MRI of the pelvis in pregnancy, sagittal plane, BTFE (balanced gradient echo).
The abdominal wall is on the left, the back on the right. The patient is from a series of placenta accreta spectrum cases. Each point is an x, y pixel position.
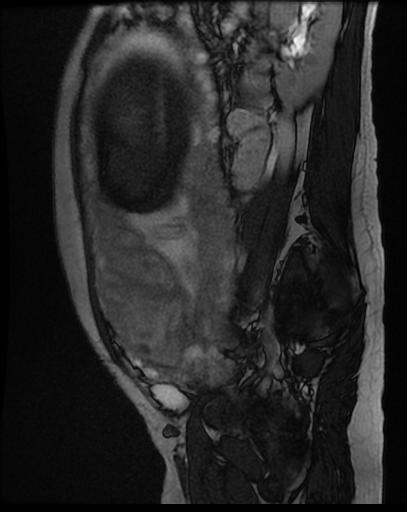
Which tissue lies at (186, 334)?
Placenta.
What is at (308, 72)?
Maternal kidney.
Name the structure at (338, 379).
Gluteal muscle.
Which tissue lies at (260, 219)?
Iliopsoas muscle.
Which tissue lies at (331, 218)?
Paraspinal muscle.